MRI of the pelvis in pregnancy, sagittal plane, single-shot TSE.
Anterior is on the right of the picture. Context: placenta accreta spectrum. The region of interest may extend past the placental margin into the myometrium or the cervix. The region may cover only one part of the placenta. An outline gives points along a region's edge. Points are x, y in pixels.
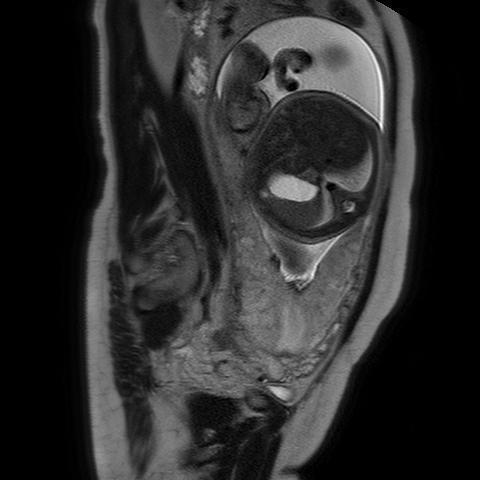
From top to bottom the placenta accreta region of interest covers roughly 60% of the picture. It fills about 8% of the picture.
Position of the placenta accreta region of interest: outline 214,91 207,126 229,220 223,333 233,358 258,377 284,382 325,358 347,319 363,282 375,218 371,212 339,237 310,286 297,292 286,286 252,215.